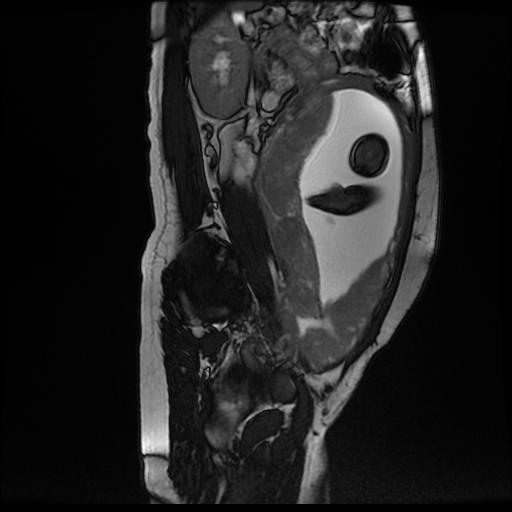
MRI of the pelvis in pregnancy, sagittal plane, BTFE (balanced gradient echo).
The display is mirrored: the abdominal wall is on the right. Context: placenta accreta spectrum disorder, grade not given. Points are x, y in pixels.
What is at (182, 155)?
Paraspinal muscle.
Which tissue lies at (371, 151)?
Fetal limb.
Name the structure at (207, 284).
Hip bone.
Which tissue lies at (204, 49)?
Maternal kidney.
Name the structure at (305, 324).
Placenta.